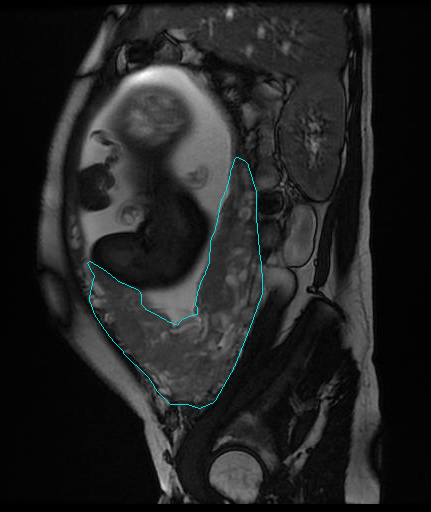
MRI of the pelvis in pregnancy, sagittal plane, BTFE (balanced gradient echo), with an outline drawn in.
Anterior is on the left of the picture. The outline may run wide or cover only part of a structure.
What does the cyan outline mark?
The placental region of interest. It takes up about 8% of the picture's area.